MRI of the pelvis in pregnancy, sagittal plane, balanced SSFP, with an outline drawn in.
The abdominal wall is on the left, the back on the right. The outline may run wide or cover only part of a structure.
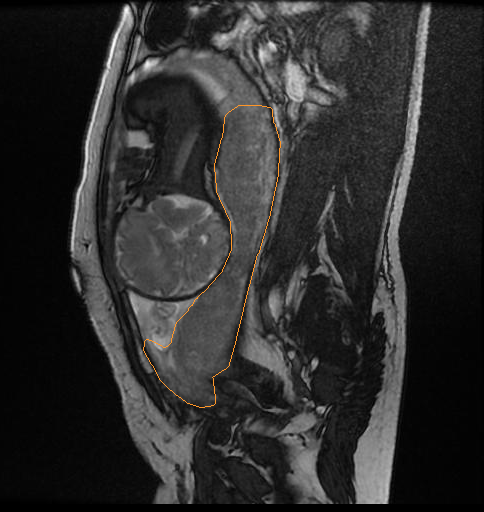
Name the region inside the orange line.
The placenta accreta region of interest. It is at most about 20% as thick as it is long.